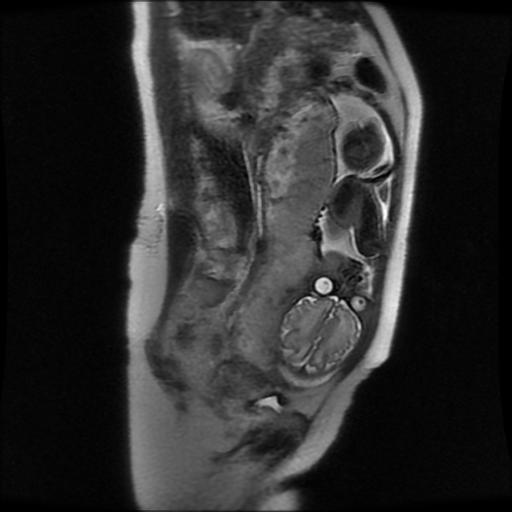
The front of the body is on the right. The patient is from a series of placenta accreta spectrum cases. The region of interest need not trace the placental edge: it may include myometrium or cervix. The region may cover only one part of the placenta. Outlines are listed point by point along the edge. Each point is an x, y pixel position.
Sagittal MRI of a pregnant patient, single-shot TSE.
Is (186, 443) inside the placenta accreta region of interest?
No.
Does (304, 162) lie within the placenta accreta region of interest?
Yes, it is inside.
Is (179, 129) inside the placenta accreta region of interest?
No, it lies outside the region.
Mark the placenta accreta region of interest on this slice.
Placenta accreta region of interest: outline (311, 90) (279, 110) (264, 141) (259, 238) (225, 308) (237, 358) (217, 369) (219, 396) (231, 402) (277, 382) (271, 339) (278, 315) (313, 263) (315, 219) (332, 173) (334, 106) (325, 92).